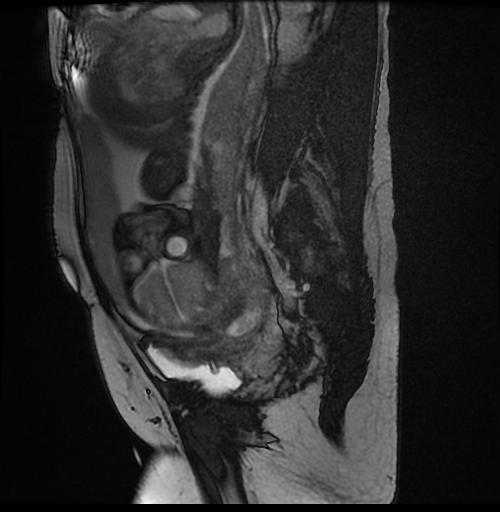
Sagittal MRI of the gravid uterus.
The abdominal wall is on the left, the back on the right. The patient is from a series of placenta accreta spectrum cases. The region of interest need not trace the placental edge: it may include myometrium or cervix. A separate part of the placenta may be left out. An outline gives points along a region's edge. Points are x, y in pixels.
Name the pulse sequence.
Balanced turbo field echo.
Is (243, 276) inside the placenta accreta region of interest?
Yes.
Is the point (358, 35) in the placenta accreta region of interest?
No, it is outside.
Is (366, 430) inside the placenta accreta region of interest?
No, it lies outside the region.
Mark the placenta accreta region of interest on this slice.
Placenta accreta region of interest: outline 256,2 266,13 272,48 245,156 245,213 278,293 283,357 267,376 254,379 220,360 212,337 220,305 220,221 208,108.